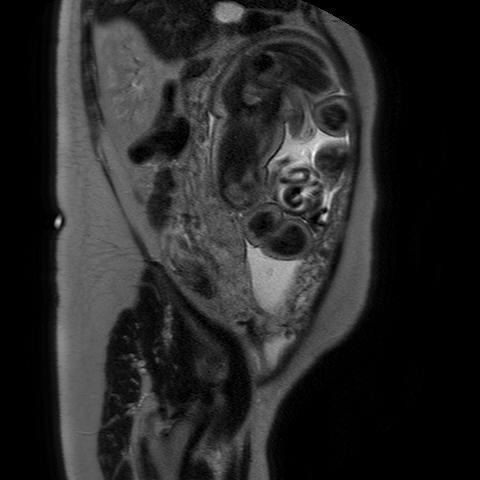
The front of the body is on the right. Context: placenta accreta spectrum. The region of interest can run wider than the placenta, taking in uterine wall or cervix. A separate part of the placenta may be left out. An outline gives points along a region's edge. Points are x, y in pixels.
Sagittal MRI of the gravid uterus.
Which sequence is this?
Single-shot turbo spin echo.
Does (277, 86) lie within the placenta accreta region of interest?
No.
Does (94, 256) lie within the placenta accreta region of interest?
No.
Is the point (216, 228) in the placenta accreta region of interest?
Yes.
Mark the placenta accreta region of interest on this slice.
Placenta accreta region of interest: outline (207, 192) (191, 197) (189, 208) (196, 240) (220, 274) (227, 298) (248, 324) (268, 331) (286, 330) (306, 308) (323, 262) (312, 262) (283, 305) (267, 312) (245, 272) (245, 245) (236, 217).